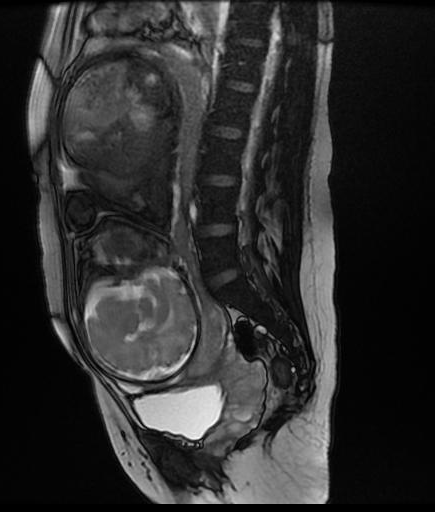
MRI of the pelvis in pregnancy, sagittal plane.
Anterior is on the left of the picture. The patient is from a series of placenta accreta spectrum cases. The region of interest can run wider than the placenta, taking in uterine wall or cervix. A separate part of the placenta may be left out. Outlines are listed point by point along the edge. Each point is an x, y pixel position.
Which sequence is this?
Balanced SSFP.
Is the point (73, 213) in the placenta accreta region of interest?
No, it is outside.
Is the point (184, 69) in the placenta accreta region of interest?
Yes.
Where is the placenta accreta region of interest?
Placenta accreta region of interest: outline 166,44 193,66 199,88 199,152 193,186 186,202 205,290 221,305 226,314 223,346 214,373 209,381 187,384 185,383 190,365 200,345 204,312 188,262 174,245 175,224 181,202 180,164 188,116 182,80 164,57.